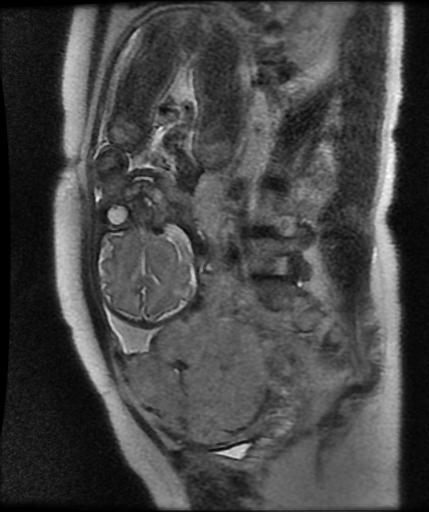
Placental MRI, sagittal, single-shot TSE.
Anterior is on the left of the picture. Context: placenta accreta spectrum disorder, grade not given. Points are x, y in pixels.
Position of the fetal trunk: (223, 107).
Position of the placenta: (209, 189).
Position of the paraspinal muscle: (353, 190) and (348, 254).
Position of the fetal brain: (160, 260).
Position of the subcutaneous fat: (151, 462) and (374, 480).
Position of the gluteal muscle: (301, 479).